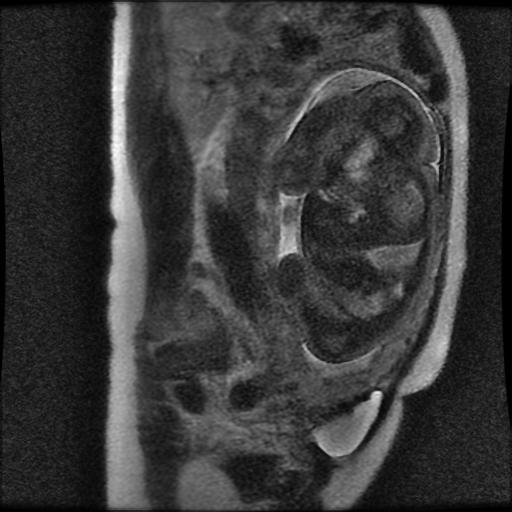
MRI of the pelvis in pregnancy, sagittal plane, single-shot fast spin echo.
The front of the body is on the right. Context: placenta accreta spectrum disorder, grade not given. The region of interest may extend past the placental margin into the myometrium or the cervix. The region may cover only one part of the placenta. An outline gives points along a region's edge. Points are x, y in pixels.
Placenta accreta region of interest: outline 272,188 257,208 253,239 263,317 292,404 310,416 321,416 335,406 367,398 398,367 429,298 436,258 385,346 354,374 322,377 307,362 298,330 281,307 271,282.
- From top to bottom the region covers roughly 45% of the picture.
- It takes up about 4% of the picture's area.